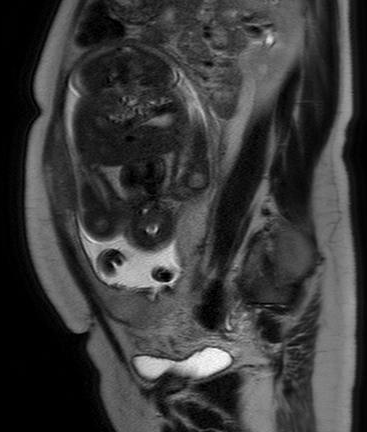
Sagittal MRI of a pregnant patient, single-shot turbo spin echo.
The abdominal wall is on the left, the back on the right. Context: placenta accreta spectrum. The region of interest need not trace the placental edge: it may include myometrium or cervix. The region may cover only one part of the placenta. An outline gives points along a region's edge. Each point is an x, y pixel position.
Placental region of interest: outline (212, 194) (191, 297) (192, 318) (172, 333) (146, 336) (103, 308) (75, 257) (70, 234) (71, 212) (76, 234) (92, 274) (110, 289) (132, 292) (141, 299) (156, 301) (160, 293) (176, 290) (186, 266) (176, 235) (185, 213).
- The region takes up about 4% of the picture's area.